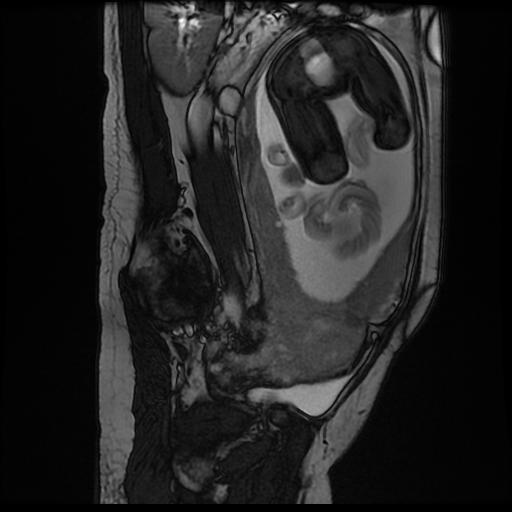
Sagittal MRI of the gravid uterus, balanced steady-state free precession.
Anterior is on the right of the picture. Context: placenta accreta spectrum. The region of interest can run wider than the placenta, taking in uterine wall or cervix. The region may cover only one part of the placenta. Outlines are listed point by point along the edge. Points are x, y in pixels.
- The region of interest for placenta accreta takes up about 7% of the picture's area.
Region of interest for placenta accreta: outline 256,159 248,179 246,206 261,286 262,335 253,348 222,350 211,371 227,390 327,382 343,375 353,362 366,324 379,322 402,296 417,202 398,237 353,291 343,299 321,304 298,290 279,214.